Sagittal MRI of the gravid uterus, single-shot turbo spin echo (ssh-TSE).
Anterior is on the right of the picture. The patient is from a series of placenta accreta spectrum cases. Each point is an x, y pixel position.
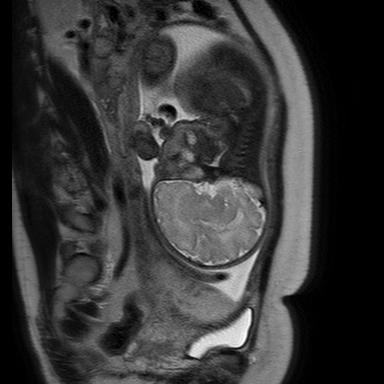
Position of the maternal bowel: (101, 64).
Position of the fetal trunk: (218, 126).
Position of the iliopsoas muscle: (99, 165).
Position of the fetal brain: (246, 233).
Position of the placenta: (150, 256).
Position of the subcutaneous fat: (270, 346).